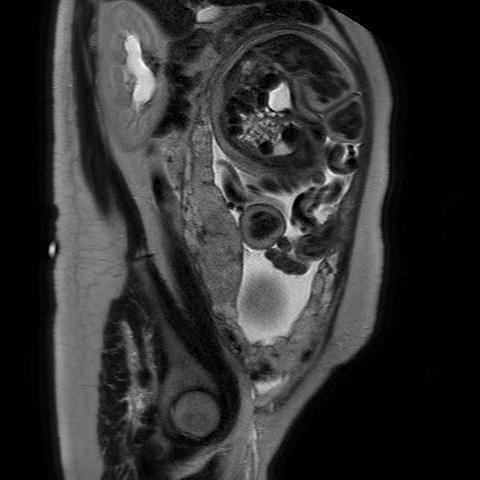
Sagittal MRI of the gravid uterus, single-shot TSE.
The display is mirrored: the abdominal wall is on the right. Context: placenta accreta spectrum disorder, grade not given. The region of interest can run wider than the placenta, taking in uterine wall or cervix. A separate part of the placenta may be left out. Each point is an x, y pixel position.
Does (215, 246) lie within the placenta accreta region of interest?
Yes.
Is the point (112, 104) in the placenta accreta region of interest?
No, it is outside.
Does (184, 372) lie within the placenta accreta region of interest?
No, it lies outside the region.